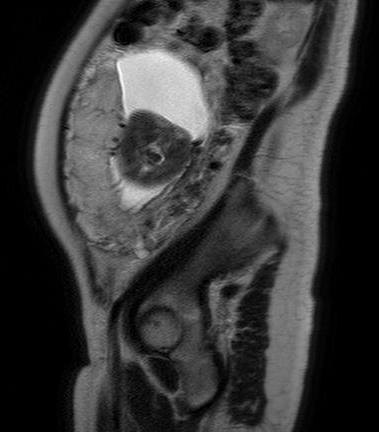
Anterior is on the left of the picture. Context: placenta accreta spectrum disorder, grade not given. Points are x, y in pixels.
Placental MRI, sagittal, single-shot turbo spin echo (ssh-TSE).
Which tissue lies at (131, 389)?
Hip or thigh muscle.
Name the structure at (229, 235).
Iliopsoas muscle.
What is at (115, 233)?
Placenta.
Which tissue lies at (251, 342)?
Gluteal muscle.
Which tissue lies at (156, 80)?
Amniotic fluid.